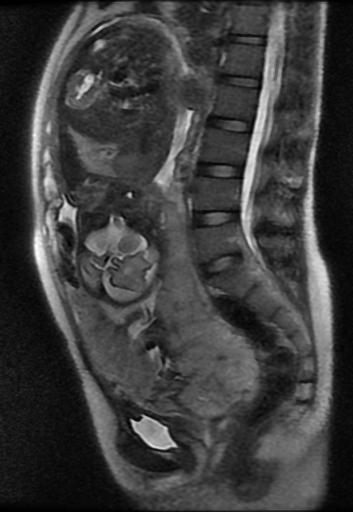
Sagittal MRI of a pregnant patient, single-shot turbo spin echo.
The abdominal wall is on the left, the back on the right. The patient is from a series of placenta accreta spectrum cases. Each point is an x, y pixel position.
Fetal trunk: (128, 145).
Fetal brain: (135, 282).
Placenta: (192, 307).
Maternal bladder: (156, 435).